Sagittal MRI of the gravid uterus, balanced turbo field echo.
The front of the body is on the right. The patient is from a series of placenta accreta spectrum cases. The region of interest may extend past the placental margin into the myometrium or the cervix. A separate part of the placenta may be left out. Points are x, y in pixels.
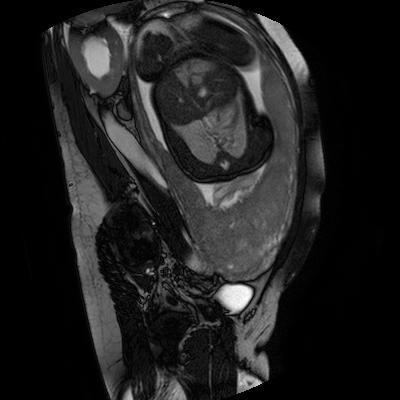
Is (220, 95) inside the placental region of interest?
No.
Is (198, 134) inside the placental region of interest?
No, it lies outside the region.
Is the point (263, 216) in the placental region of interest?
Yes, it lies within the region.